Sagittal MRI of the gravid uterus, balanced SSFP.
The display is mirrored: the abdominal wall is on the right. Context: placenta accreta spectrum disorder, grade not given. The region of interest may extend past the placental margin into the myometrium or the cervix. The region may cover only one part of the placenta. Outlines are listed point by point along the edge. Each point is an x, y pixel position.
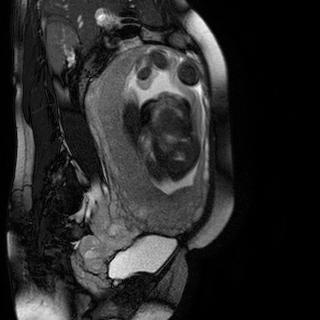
Measurements: From top to bottom the placenta accreta region of interest covers roughly 65% of the picture.
Placenta accreta region of interest: outline 145,47 130,49 104,64 85,92 105,179 105,189 93,206 90,228 104,246 115,251 145,233 182,235 204,215 210,197 207,133 193,185 172,195 151,187 139,157 126,143 120,129 119,92.